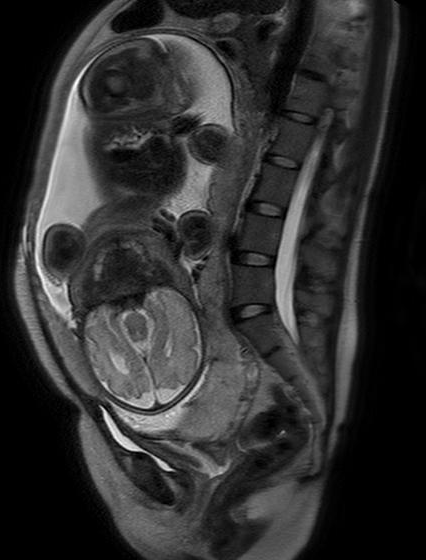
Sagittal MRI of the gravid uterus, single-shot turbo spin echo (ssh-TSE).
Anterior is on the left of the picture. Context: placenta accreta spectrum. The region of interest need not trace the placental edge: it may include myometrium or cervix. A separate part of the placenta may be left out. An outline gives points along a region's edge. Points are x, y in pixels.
Placental region of interest: outline (236, 134) (245, 159) (244, 181) (223, 268) (229, 314) (257, 362) (257, 387) (236, 430) (236, 459) (208, 477) (173, 464) (137, 440) (72, 378) (39, 306) (39, 285) (73, 337) (91, 382) (111, 412) (136, 432) (173, 430) (210, 368) (211, 336) (201, 275) (213, 246) (214, 175).
The region spans about 60% of the picture's height. It fills about 6% of the picture.